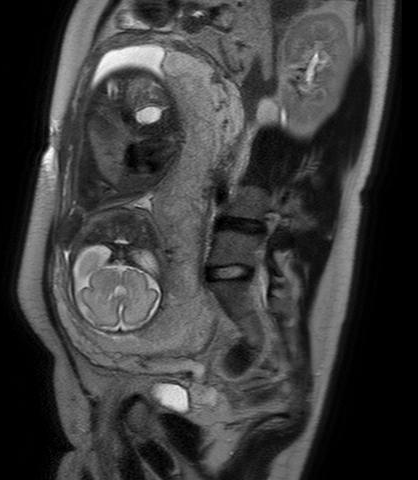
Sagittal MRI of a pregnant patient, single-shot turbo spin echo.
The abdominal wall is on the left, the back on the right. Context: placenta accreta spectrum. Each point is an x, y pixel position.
Position of the amniotic fluid: (113, 59).
Position of the placenta: (194, 86) and (201, 152).
Position of the fetal trunk: (106, 116) and (149, 156).
Position of the paraspinal muscle: (335, 145) and (320, 193).
Position of the iliopsoas muscle: (277, 157).